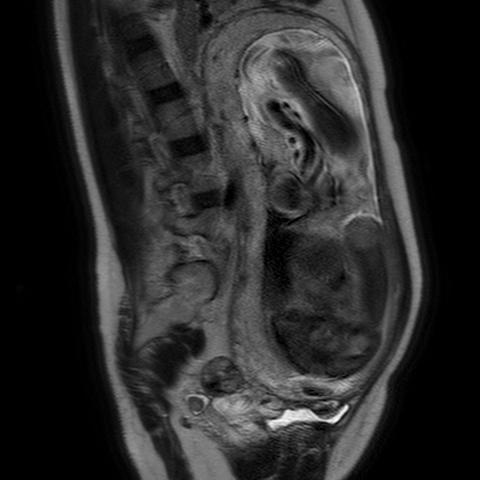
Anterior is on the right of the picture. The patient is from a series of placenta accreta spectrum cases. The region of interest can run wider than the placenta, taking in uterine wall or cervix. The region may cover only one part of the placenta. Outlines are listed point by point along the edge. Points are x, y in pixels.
Sagittal MRI of the gravid uterus, single-shot turbo spin echo.
The region of interest for placenta accreta spans about 80% of the picture's height.
Region of interest for placenta accreta: outline 288,6 253,8 216,27 204,51 204,86 230,177 237,183 239,257 229,329 235,358 242,373 266,392 304,398 278,365 265,333 259,282 264,185 231,78 248,43 284,28 306,28 323,34 349,59 348,45 341,35 319,17.